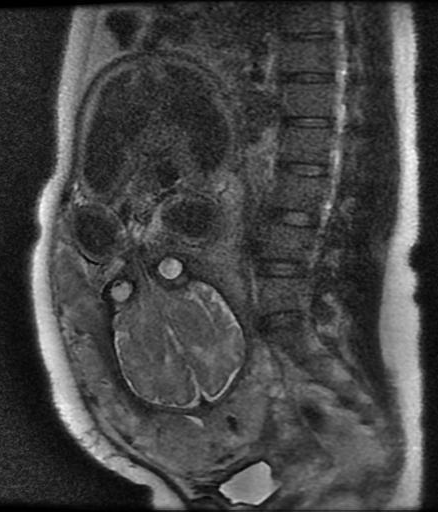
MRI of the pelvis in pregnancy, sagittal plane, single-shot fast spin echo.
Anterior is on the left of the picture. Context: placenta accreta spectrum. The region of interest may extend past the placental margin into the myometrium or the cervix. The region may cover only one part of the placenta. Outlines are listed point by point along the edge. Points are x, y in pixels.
The region of interest for placenta accreta spans about 50% of the picture's height. It fills about 9% of the picture.
Position of the region of interest for placenta accreta: outline 61,226 100,305 123,388 141,409 195,418 220,411 246,379 253,353 266,343 315,439 309,463 285,475 257,457 192,477 124,440 74,371 56,280.